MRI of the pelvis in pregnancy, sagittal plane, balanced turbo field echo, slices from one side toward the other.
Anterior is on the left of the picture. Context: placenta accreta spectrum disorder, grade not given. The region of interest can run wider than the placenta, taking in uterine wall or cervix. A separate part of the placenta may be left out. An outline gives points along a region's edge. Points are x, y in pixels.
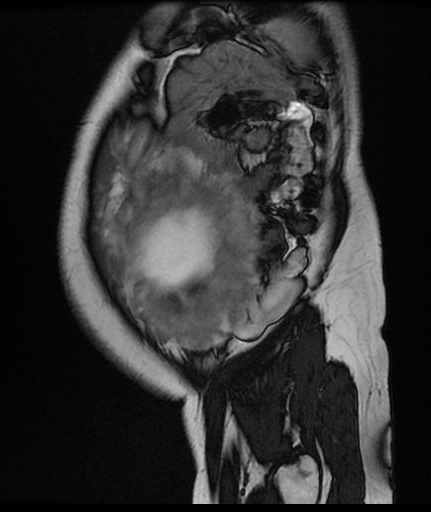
Image 1: placental region of interest, outline 195,178 221,184 250,208 259,241 259,283 250,312 224,342 206,349 165,339 134,296 134,272 169,288 194,286 207,272 208,229 188,201.
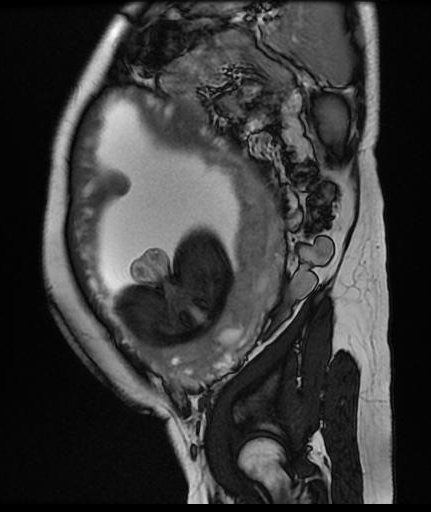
Image 2: region of interest, outline 143,88 192,102 229,145 257,165 286,219 283,275 260,332 259,346 246,352 228,372 189,387 159,376 137,358 118,319 162,348 204,341 213,334 224,320 235,289 236,256 232,249 241,203 230,169 206,158 200,149 173,145 159,136 135,92.
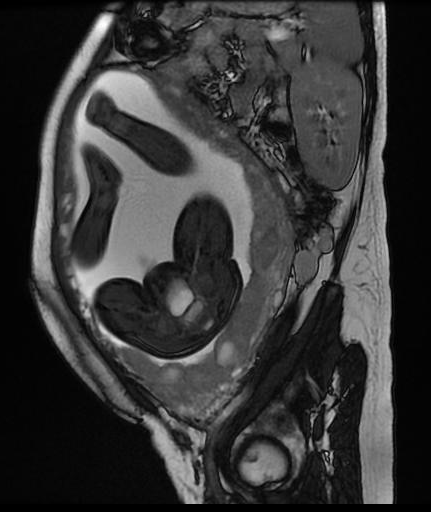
Image 3: region of interest, outline 156,76 167,76 195,97 276,180 293,246 282,300 257,353 238,390 203,424 186,423 166,410 123,371 116,350 134,349 160,367 190,369 211,358 255,276 251,247 254,191 238,160 176,117 160,94.
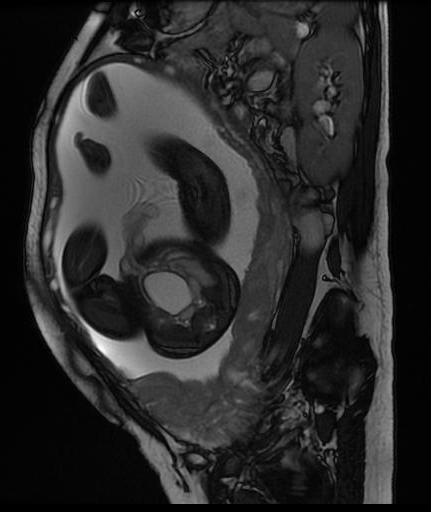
Image 4: region of interest, outline 244,143 257,145 272,166 292,235 289,259 263,346 267,396 245,431 215,447 196,447 177,441 147,415 122,379 160,372 213,384 222,375 262,218 259,179.
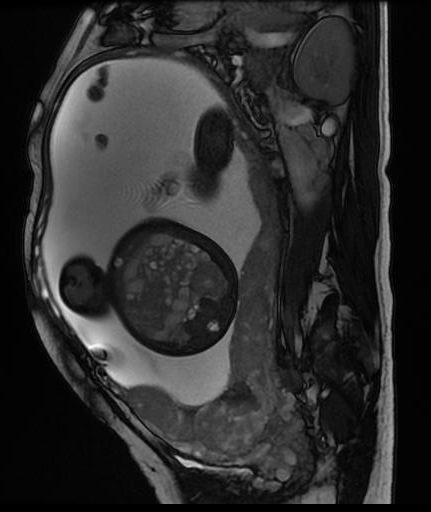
Image 5: region of interest, outline 239,128 249,132 249,140 265,159 282,231 274,325 277,366 306,429 310,463 306,471 284,477 205,466 185,457 154,434 120,394 132,387 148,386 195,409 219,401 230,390 230,344 240,315 240,273 262,222 262,207 252,187.
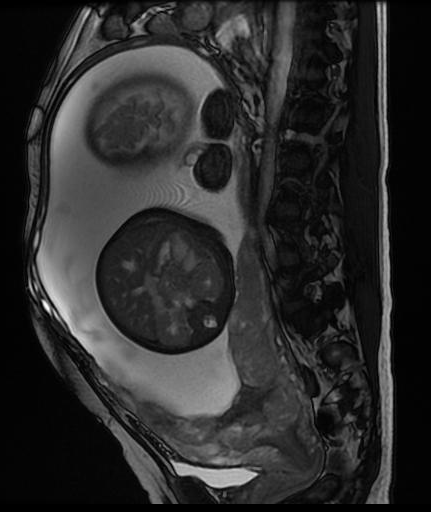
Image 6: region of interest, outline 255,222 275,317 310,397 312,423 324,449 322,468 307,477 272,472 259,464 215,469 181,461 100,379 99,366 124,389 171,417 214,420 228,413 241,384 229,338 229,311 239,289 239,250.
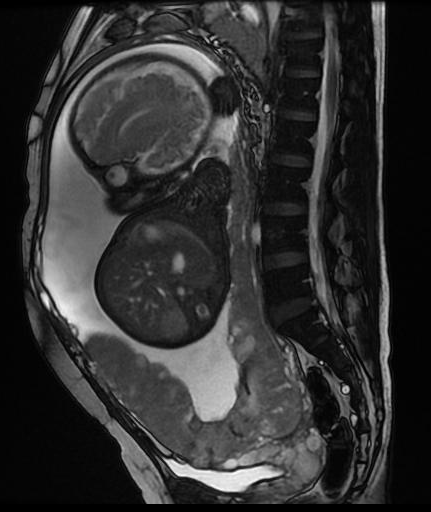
Image 7: region of interest, outline 243,134 254,263 261,277 263,306 284,344 295,349 321,455 309,485 301,485 271,464 225,473 190,465 148,434 108,383 98,381 86,351 87,340 95,334 124,339 152,366 165,365 168,375 184,385 198,420 220,422 230,412 239,389 239,370 229,335 229,297 237,247 232,210.
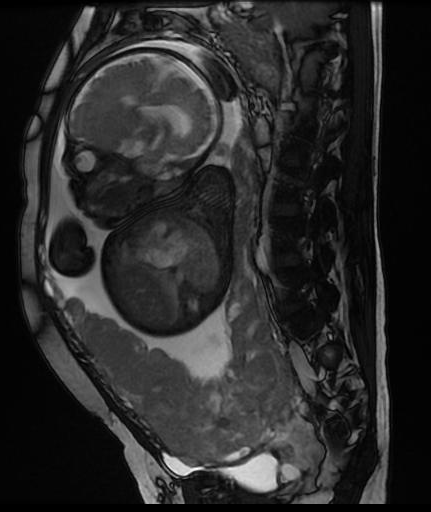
Image 8: region of interest, outline 248,123 263,164 251,258 303,380 304,410 322,450 312,479 275,455 222,467 177,458 100,379 76,344 61,297 131,334 148,355 167,354 197,386 224,376 232,362 226,299 235,253 235,156.
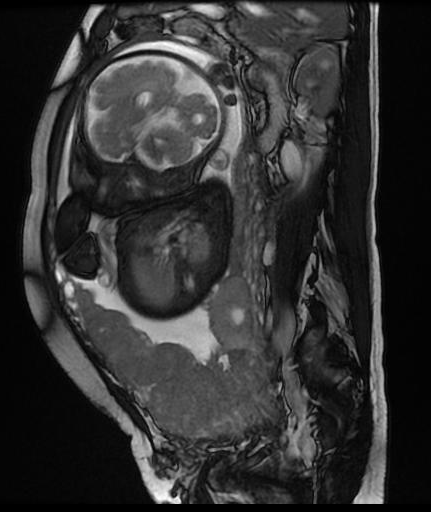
Image 9: region of interest, outline 250,147 263,220 264,334 276,372 280,427 228,443 185,441 164,435 103,365 73,284 151,346 208,362 221,348 209,311 229,278 232,183 237,160.
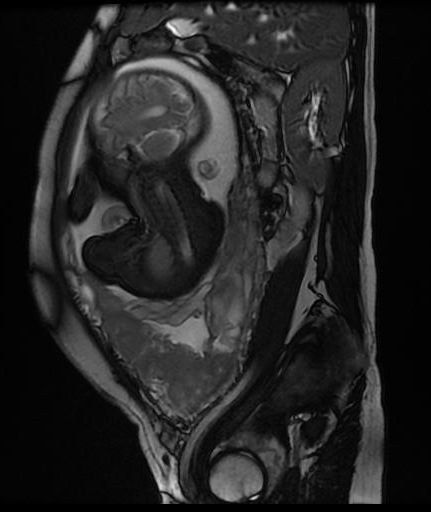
Image 10: region of interest, outline 245,155 266,259 259,307 235,377 182,422 149,399 103,341 73,293 75,269 114,294 124,314 150,333 204,355 209,295 228,241 229,190.
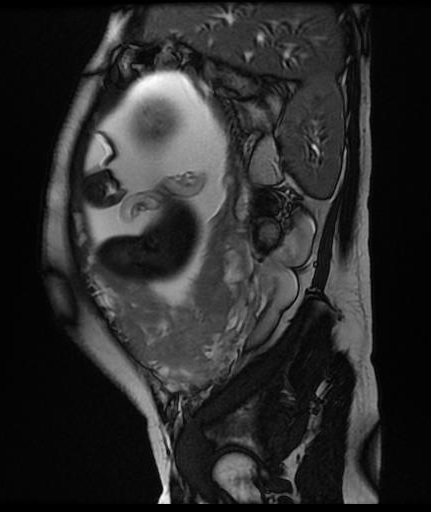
Image 11: region of interest, outline 240,161 251,192 256,304 231,371 189,395 142,363 108,318 92,285 87,247 97,264 142,284 159,306 192,308 222,211 224,182.
The region is largest on image 8.